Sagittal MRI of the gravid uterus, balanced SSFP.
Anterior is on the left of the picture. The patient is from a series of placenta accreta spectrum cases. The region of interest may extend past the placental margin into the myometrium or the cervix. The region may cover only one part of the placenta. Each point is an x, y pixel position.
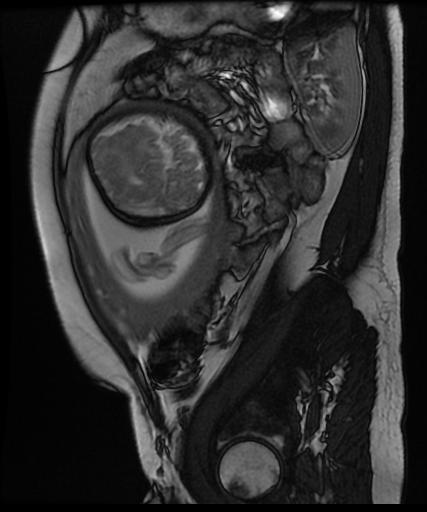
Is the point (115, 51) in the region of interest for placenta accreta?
No, it is outside.
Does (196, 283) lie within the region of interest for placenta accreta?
Yes, it is inside.